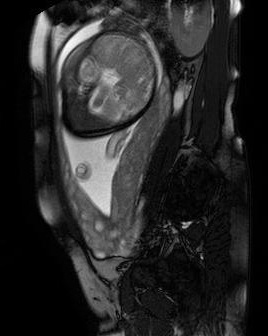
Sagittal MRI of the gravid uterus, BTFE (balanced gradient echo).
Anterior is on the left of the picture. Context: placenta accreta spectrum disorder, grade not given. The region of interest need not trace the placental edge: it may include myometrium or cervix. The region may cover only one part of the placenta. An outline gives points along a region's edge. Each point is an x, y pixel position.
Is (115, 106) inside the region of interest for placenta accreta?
No, it lies outside the region.
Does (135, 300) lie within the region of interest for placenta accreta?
No, it lies outside the region.
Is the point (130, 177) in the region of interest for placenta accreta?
Yes, it lies within the region.
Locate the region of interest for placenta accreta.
Region of interest for placenta accreta: outline 167,74 171,111 145,174 136,211 139,230 125,256 116,254 97,257 83,239 67,205 62,187 64,157 69,174 93,206 105,219 110,217 116,171.